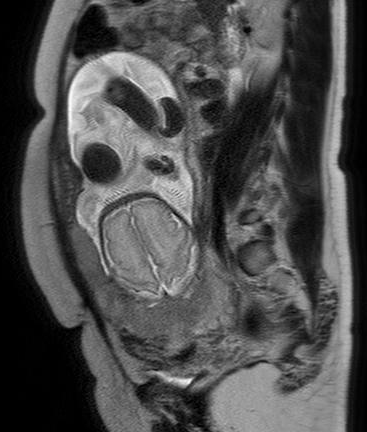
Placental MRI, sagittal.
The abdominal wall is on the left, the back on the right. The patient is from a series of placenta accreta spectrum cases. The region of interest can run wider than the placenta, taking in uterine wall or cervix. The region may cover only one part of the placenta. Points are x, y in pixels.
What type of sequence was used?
Single-shot turbo spin echo (ssh-TSE).
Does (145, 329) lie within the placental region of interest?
Yes, it lies within the region.
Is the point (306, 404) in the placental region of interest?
No, it lies outside the region.